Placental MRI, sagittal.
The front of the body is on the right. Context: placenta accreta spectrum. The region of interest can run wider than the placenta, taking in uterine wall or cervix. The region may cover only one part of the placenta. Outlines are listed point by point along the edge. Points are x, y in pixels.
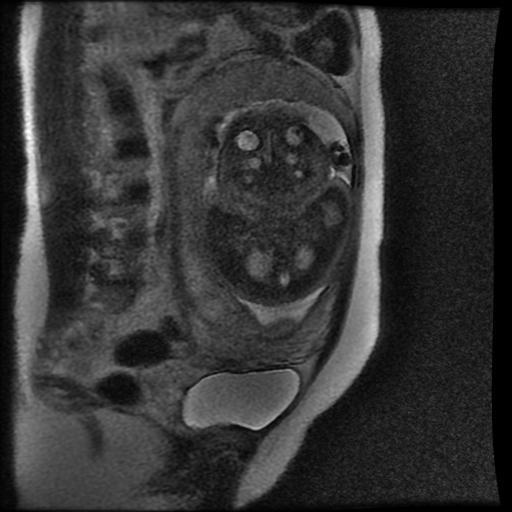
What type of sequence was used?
Single-shot TSE.
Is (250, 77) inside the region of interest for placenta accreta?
Yes, it is inside.
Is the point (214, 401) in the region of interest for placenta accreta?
No, it is outside.
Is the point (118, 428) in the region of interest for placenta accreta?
No, it lies outside the region.
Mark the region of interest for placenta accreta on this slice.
Region of interest for placenta accreta: outline 265,50 233,56 202,74 173,102 163,121 173,279 181,318 190,350 217,370 282,367 291,357 283,341 270,337 219,284 205,258 197,221 196,183 213,121 234,105 285,97 310,102 337,117 356,144 359,132 344,94 326,73 298,57.